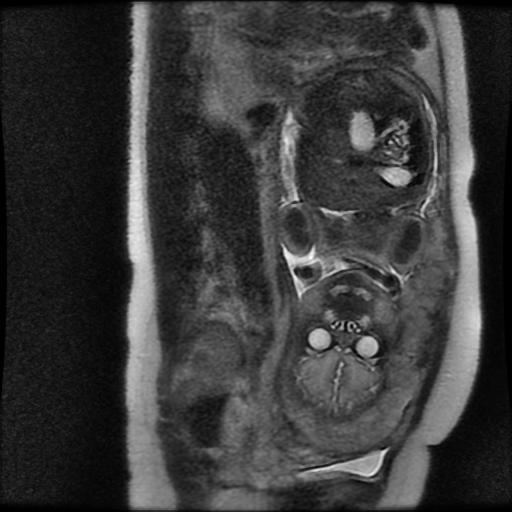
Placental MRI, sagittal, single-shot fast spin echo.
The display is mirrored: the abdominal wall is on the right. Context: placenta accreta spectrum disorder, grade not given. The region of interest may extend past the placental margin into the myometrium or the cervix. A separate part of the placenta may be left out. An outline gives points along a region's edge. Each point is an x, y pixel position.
Position of the placenta accreta region of interest: outline 435,206 427,244 402,297 398,351 379,400 342,422 325,422 298,403 288,391 284,364 280,369 280,397 306,446 330,454 365,449 401,426 442,310 451,253 446,212.
The region fills about 4% of the picture.